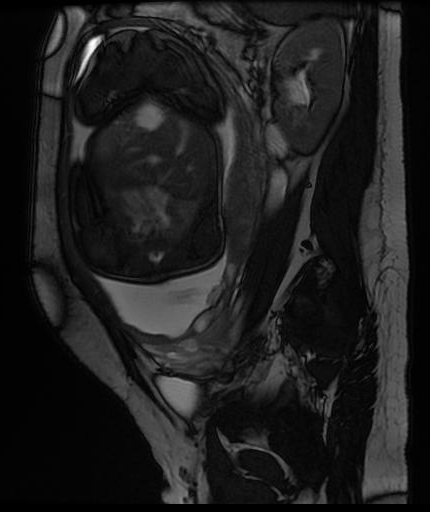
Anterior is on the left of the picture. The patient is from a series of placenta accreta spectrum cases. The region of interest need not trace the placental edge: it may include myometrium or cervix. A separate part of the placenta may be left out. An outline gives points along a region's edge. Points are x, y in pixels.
Placental MRI, sagittal, BTFE (balanced gradient echo).
Placental region of interest: outline 215,62 231,69 257,102 265,129 264,179 245,258 236,343 216,371 195,375 159,362 125,325 153,336 179,339 207,310 227,269 226,180 233,162 233,117 212,69.
- The region takes up about 5% of the picture's area.